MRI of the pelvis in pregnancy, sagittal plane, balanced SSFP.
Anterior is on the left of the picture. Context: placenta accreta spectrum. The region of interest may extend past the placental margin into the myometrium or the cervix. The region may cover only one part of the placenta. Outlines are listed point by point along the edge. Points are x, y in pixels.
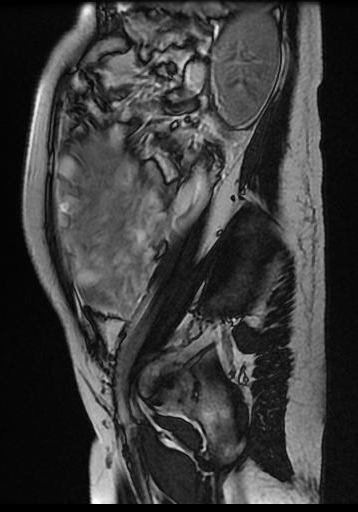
Region of interest for placenta accreta: outline 101,134 128,142 153,173 164,201 159,244 128,315 81,301 61,235 55,173 73,140.
- The region spans about 35% of the picture's height.
- It fills about 8% of the picture.